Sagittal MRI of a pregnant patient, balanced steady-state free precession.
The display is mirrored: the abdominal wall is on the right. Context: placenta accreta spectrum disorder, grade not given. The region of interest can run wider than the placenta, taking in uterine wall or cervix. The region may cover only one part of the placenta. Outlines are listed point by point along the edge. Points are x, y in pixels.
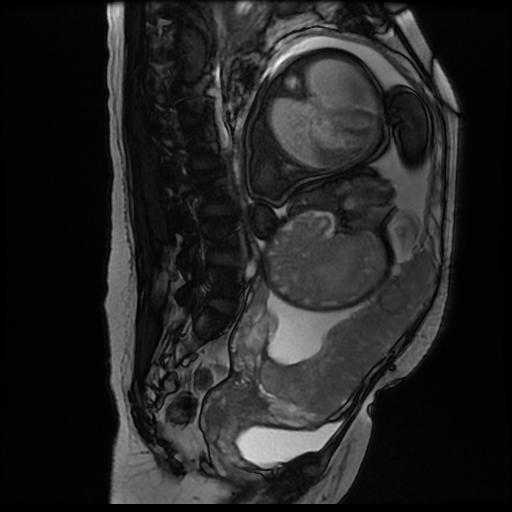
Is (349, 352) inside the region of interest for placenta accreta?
Yes, it is inside.
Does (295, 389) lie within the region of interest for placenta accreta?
Yes, it lies within the region.
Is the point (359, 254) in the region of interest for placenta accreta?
No.
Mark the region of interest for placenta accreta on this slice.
Region of interest for placenta accreta: outline 427,250 422,258 403,266 362,311 329,330 313,357 285,366 265,352 278,317 267,312 257,274 228,344 228,377 207,393 202,405 198,424 203,434 211,443 229,443 248,424 315,428 322,423 406,332 431,296 435,270.